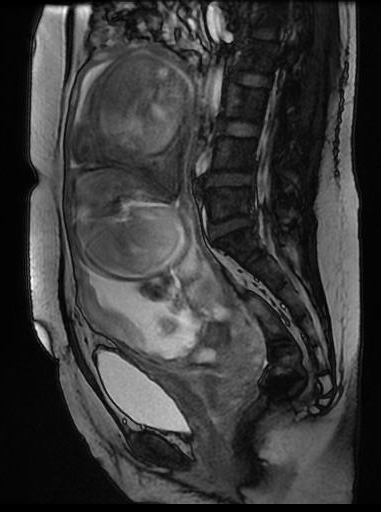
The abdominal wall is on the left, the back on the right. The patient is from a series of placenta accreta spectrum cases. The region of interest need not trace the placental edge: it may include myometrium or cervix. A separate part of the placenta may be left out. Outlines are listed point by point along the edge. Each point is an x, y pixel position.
Placental MRI, sagittal.
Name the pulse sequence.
Balanced steady-state free precession.
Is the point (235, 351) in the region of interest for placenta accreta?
Yes.
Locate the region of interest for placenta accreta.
Region of interest for placenta accreta: outline 191,189 203,239 259,327 265,346 261,375 245,404 217,417 203,417 189,408 176,392 146,374 114,342 91,328 83,318 74,282 77,268 98,302 125,317 140,333 147,352 164,359 190,354 208,322 192,304 181,281 181,268 191,250 191,226 182,201 184,192.